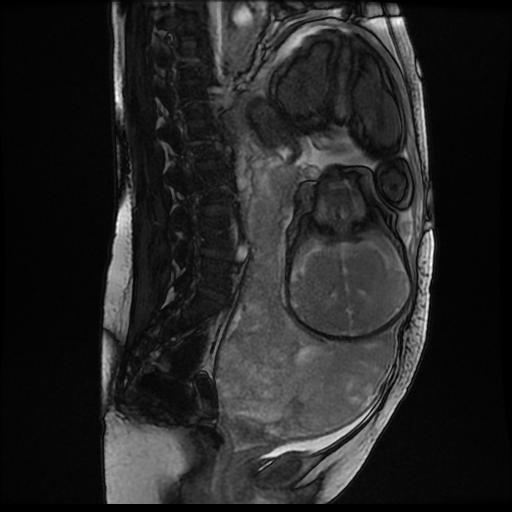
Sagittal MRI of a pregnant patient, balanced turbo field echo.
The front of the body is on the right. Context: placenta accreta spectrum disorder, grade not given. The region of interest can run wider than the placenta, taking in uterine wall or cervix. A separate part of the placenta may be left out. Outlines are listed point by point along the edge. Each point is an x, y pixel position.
Placenta accreta region of interest: outline 263,151 249,177 241,283 212,369 223,420 246,444 330,432 361,412 397,355 393,336 337,346 302,333 285,316 279,234 303,167.
The region is at most about 40% as thick as it is long. It takes up about 9% of the picture's area.